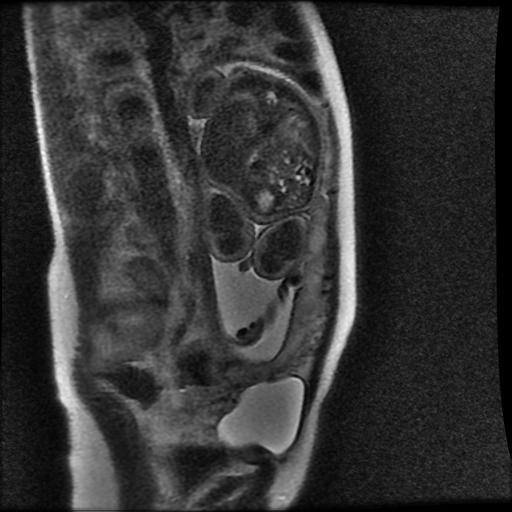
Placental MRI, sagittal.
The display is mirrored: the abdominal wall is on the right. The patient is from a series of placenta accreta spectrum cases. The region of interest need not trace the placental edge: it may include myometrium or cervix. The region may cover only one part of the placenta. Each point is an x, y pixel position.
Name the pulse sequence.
Single-shot fast spin echo.
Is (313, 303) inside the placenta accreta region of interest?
Yes, it is inside.
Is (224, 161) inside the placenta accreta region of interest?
No, it lies outside the region.